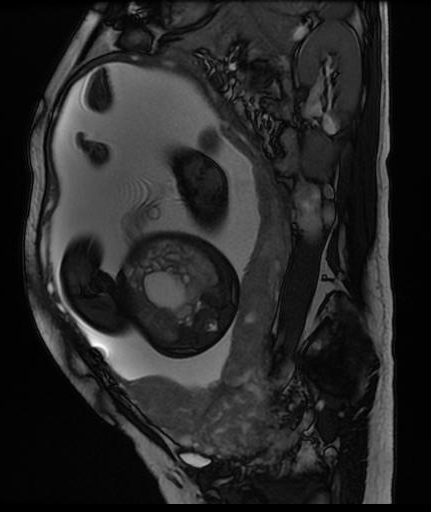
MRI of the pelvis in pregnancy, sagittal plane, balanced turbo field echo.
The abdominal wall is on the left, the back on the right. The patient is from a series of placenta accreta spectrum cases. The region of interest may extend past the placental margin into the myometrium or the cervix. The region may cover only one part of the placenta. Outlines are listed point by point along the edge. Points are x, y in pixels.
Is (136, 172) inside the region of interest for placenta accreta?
No, it lies outside the region.
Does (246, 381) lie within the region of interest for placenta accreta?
Yes.
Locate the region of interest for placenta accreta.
Region of interest for placenta accreta: outline (255, 156) (275, 174) (284, 191) (290, 210) (290, 246) (270, 333) (268, 370) (278, 421) (263, 457) (243, 462) (187, 452) (132, 403) (117, 375) (123, 380) (159, 378) (184, 391) (211, 385) (222, 377) (235, 348) (246, 273) (264, 222).